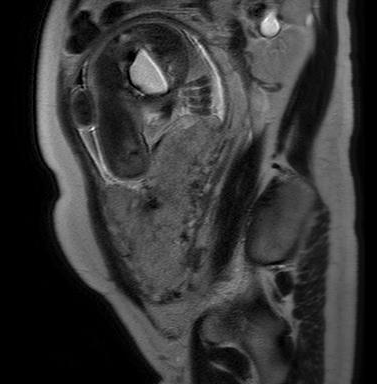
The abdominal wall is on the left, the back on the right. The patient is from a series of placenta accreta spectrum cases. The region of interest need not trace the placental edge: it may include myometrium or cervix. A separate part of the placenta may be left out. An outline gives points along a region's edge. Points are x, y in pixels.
Sagittal MRI of the gravid uterus, single-shot TSE.
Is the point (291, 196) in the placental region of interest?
No, it lies outside the region.
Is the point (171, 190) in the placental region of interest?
Yes, it is inside.
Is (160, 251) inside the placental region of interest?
Yes, it is inside.
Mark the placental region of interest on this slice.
Placental region of interest: outline 207,117 235,134 195,230 182,294 159,302 147,297 114,253 103,221 101,185 136,192 162,138.